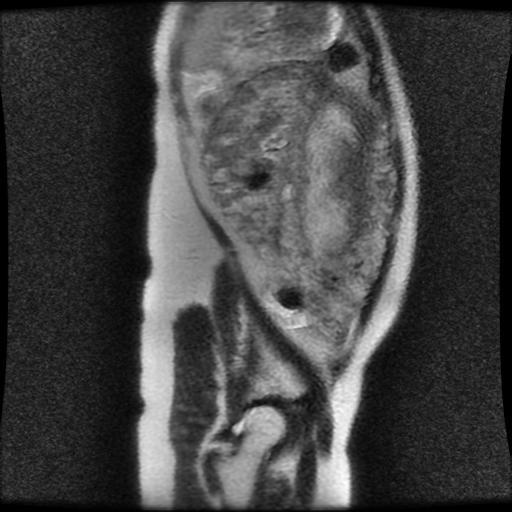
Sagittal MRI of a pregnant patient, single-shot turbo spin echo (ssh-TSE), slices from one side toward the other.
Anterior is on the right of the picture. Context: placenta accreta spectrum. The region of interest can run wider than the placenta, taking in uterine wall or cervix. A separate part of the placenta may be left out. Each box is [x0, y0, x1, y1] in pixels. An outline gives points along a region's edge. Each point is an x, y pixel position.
Image 1: region of interest for placenta accreta, outline 288,162 282,192 286,254 306,285 311,323 332,336 346,337 372,285 384,245 391,190 386,167 380,163 345,251 340,256 323,257 304,232 298,171.
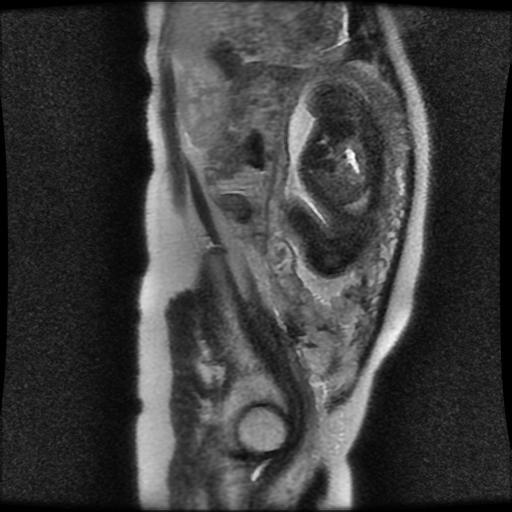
Image 2: region of interest, outline 276,234 267,253 277,282 304,330 307,365 319,379 334,386 352,369 364,338 377,294 378,254 358,282 349,282 341,294 322,301 301,284 291,250.
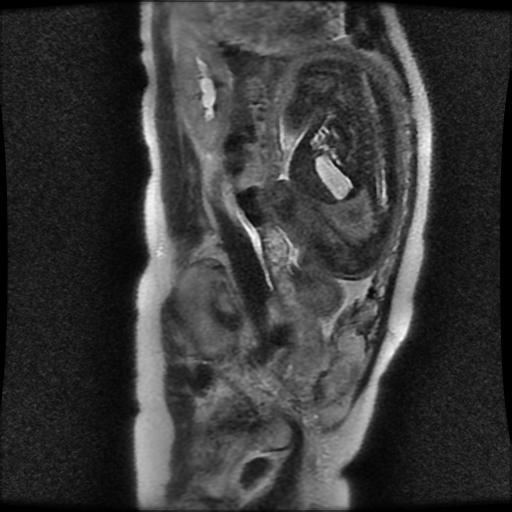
Image 3: region of interest, outline 278,255 267,261 283,305 287,341 261,372 263,381 298,410 331,406 349,389 366,361 376,330 378,293 348,304 326,340 319,324 292,292.
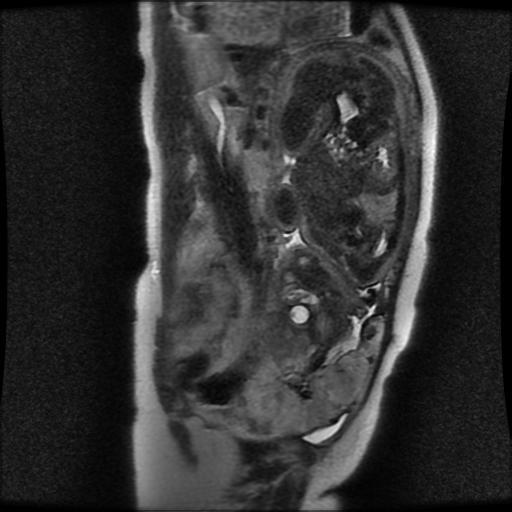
Image 4: region of interest, outline 386,284 376,310 362,325 358,348 343,353 335,364 311,378 288,380 273,368 270,358 264,357 240,400 223,412 231,433 239,439 263,442 298,437 338,423 365,382 381,343.
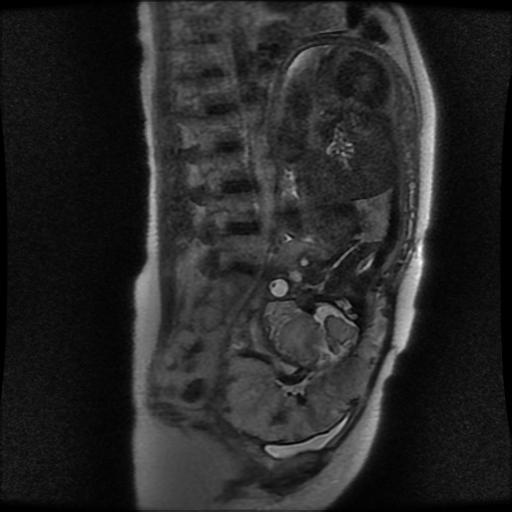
Image 5: region of interest, outline 385,278 377,279 368,298 368,324 357,354 309,382 298,397 283,391 271,357 253,342 252,321 261,287 254,292 237,309 223,354 212,404 212,416 222,431 262,445 292,444 338,424 361,399 378,358 388,315.
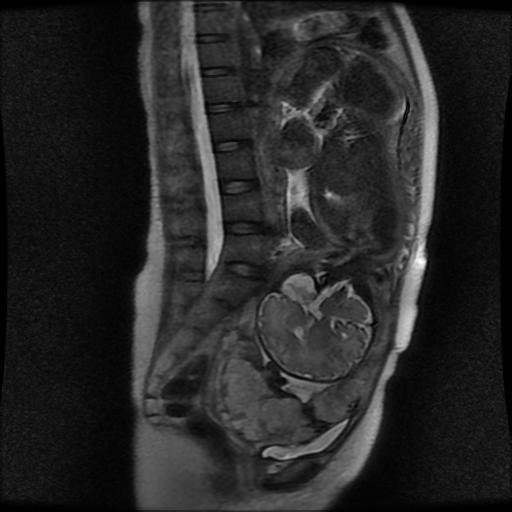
Image 6: region of interest, outline 390,273 370,275 378,296 380,324 369,363 352,379 322,387 304,402 267,379 252,337 255,295 246,298 223,325 213,352 205,387 208,414 237,445 252,452 274,445 308,443 342,421 364,401 388,345 395,309 395,284.
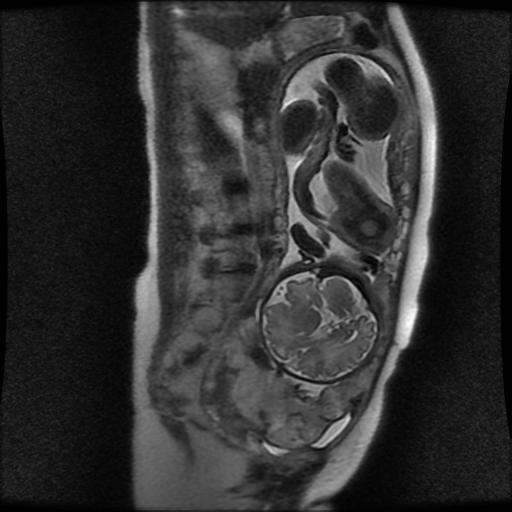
Image 7: region of interest, outline 277,258 236,312 218,344 204,384 211,421 229,438 260,439 281,448 295,448 318,438 335,420 352,411 381,361 391,322 384,271 376,278 385,311 373,357 341,383 328,387 320,398 297,396 275,373 257,341 255,307 273,282.
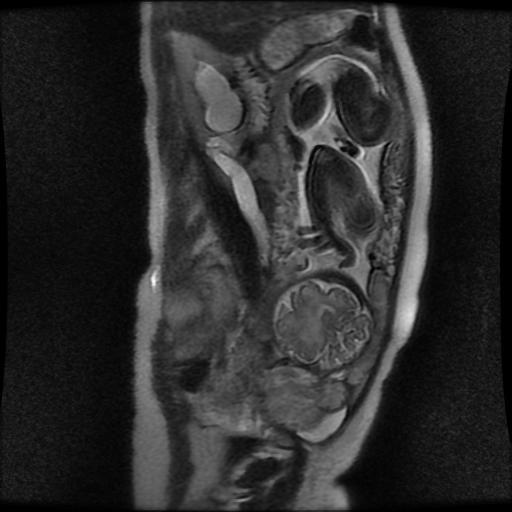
Image 8: region of interest, outline 385,244 376,248 369,282 375,329 365,352 342,380 301,372 273,360 271,328 276,299 293,275 288,256 239,328 228,373 228,398 234,408 250,409 280,430 310,431 326,411 338,410 351,398 378,349 389,308 393,259.
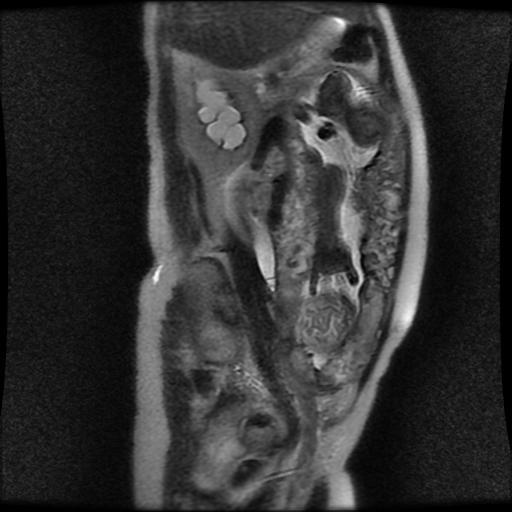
Image 9: region of interest, outline 371,252 366,258 362,314 346,342 318,366 300,347 292,319 295,273 279,265 274,273 283,318 282,343 295,375 308,387 322,391 338,384 354,374 371,354 384,318 388,288 387,264.
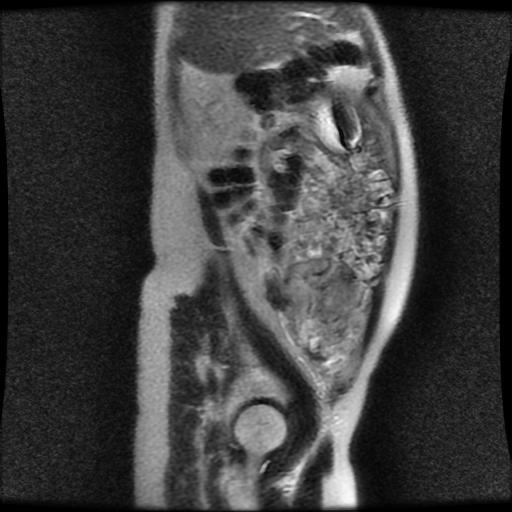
Image 10: region of interest, box [284, 246, 372, 376].